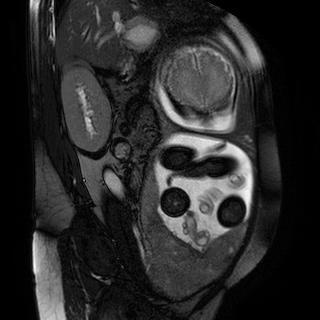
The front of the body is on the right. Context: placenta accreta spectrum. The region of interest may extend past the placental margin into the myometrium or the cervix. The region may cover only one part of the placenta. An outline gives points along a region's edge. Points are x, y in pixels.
Sagittal MRI of a pregnant patient, balanced turbo field echo.
Region of interest for placenta accreta: outline (149, 157) (140, 208) (151, 279) (160, 293) (170, 298) (191, 297) (219, 277) (233, 259) (244, 240) (248, 220) (206, 244) (200, 253) (172, 237) (157, 211) (158, 194).
Measurements: The region spans about 45% of the picture's height.